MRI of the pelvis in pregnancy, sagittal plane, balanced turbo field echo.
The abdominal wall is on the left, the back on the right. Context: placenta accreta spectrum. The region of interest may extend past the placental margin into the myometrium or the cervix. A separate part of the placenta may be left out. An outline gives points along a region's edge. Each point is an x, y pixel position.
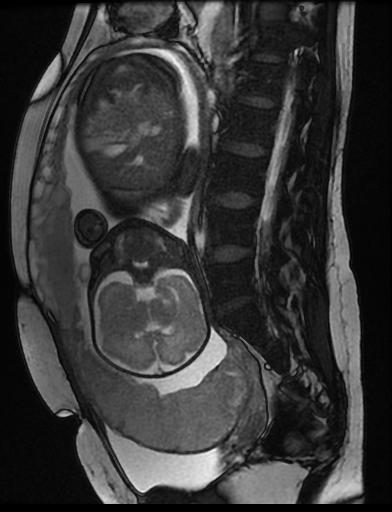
From top to bottom the placenta accreta region of interest covers roughly 50% of the picture. It takes up about 9% of the picture's area.
{"placenta accreta region of interest": "outline 67,190 82,337 93,358 108,372 131,384 150,385 158,398 164,398 196,388 224,360 230,342 242,343 261,367 267,415 259,433 240,440 237,421 218,444 201,451 172,452 147,446 107,425 83,390 28,268 28,236 35,214 48,196"}